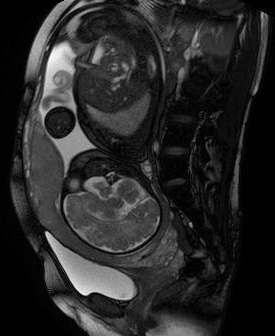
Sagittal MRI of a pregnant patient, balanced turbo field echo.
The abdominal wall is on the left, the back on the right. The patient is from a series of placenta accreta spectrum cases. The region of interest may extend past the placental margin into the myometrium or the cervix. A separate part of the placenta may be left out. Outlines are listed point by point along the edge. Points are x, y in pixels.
The region of interest for placenta accreta spans about 50% of the picture's height.
Position of the region of interest for placenta accreta: outline 34,114 42,132 55,145 61,157 61,186 53,204 68,229 85,245 101,253 112,257 131,255 143,250 157,238 163,225 162,197 173,214 171,225 176,230 177,247 184,254 184,264 173,278 156,286 147,286 127,270 72,250 39,221 28,199 23,162 23,130 26,119.